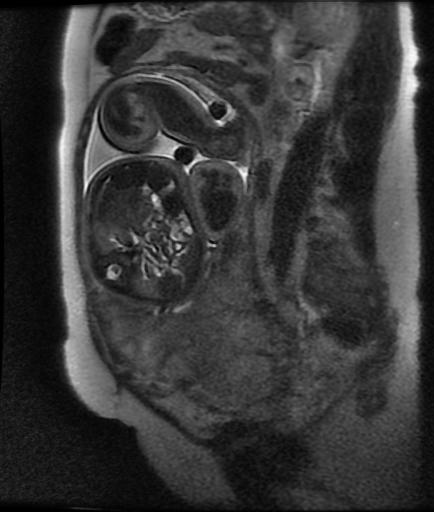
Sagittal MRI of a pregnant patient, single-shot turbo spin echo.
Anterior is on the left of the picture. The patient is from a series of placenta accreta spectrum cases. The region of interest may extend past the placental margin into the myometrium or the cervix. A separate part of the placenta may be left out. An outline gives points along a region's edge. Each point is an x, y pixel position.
{"placenta accreta region of interest": "outline (251, 201) (260, 276) (308, 346) (300, 392) (265, 414) (221, 414) (185, 387) (165, 396) (136, 391) (99, 328) (91, 285) (160, 317) (192, 308) (217, 245)"}
From top to bottom the region covers roughly 40% of the picture.